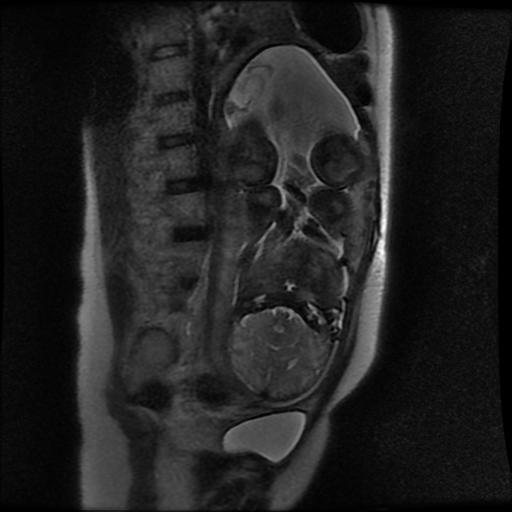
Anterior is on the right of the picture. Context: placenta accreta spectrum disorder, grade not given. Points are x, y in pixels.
Sagittal MRI of a pregnant patient, single-shot turbo spin echo.
Position of the maternal bowel: (277, 30) and (337, 35).
Position of the amniotic fluid: (304, 104).
Position of the fetal limb: (332, 148).
Position of the myometrium: (218, 359).